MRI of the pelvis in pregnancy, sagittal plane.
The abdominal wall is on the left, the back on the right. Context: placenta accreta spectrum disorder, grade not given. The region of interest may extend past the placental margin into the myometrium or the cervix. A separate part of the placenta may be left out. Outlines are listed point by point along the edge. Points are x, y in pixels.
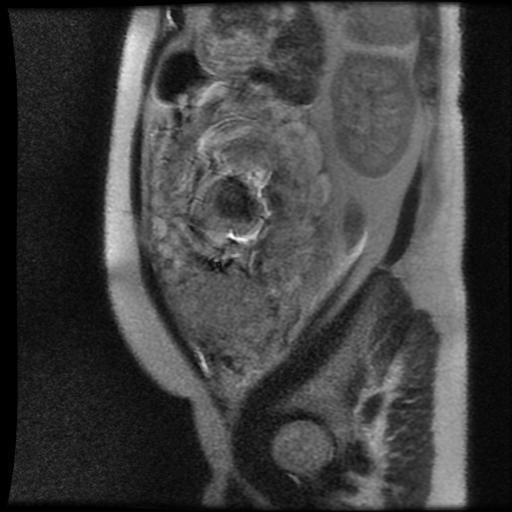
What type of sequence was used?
Single-shot turbo spin echo (ssh-TSE).
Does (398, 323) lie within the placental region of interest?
No, it lies outside the region.
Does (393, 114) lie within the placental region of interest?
No, it lies outside the region.
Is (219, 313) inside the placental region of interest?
Yes.
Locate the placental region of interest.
Placental region of interest: outline (297, 176) (320, 176) (327, 201) (303, 295) (277, 356) (245, 375) (196, 346) (168, 291) (172, 271) (224, 277) (233, 269) (256, 282) (273, 225) (266, 192) (275, 177).